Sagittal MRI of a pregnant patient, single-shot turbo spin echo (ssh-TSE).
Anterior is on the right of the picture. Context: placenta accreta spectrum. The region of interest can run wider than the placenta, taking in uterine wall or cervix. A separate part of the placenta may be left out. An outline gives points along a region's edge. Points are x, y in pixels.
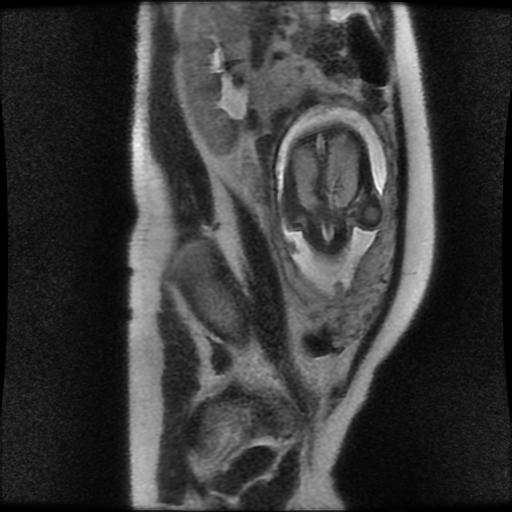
Position of the placental region of interest: outline 389,175 382,195 382,223 378,238 356,267 352,287 342,299 318,294 305,278 286,268 302,298 325,322 347,329 371,311 384,283 394,244 394,200.
The region is at most about 20% as thick as it is long. It takes up about 2% of the picture's area.